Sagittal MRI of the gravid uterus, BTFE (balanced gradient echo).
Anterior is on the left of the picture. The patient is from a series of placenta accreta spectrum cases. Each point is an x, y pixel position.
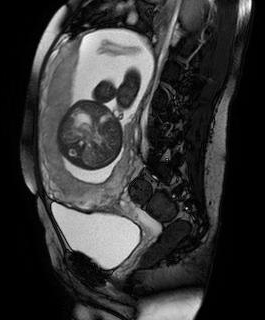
Position of the paraspinal muscle: (221, 29) and (201, 98).
Position of the amniotic fluid: (90, 73).
Position of the fetal brain: (99, 137).
Position of the placenta: (77, 188).
Position of the rectum or sigmoid colon: (155, 203).
Position of the pubic bone: (86, 272).